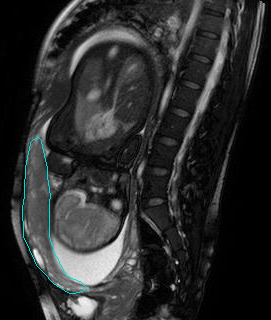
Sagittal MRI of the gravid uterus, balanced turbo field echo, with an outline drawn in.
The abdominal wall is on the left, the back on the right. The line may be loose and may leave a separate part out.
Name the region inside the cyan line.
The region of interest for placenta accreta. It fills about 3% of the picture. It spans about 50% of the picture's height.